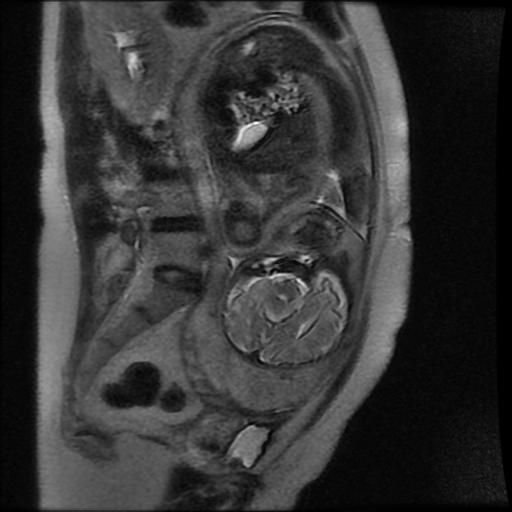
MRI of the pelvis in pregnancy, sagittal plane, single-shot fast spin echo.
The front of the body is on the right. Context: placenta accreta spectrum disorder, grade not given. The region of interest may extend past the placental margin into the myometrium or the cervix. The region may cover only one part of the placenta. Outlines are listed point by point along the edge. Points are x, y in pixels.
The region of interest for placenta accreta is at most about 15% as thick as it is long.
Position of the region of interest for placenta accreta: outline (214, 43) (203, 48) (182, 84) (174, 107) (175, 138) (202, 206) (211, 262) (202, 294) (186, 327) (183, 346) (185, 372) (209, 408) (264, 416) (292, 408) (314, 392) (339, 358) (336, 348) (324, 361) (304, 368) (265, 368) (244, 361) (229, 348) (216, 328) (220, 290) (228, 265) (201, 153) (196, 116) (206, 60).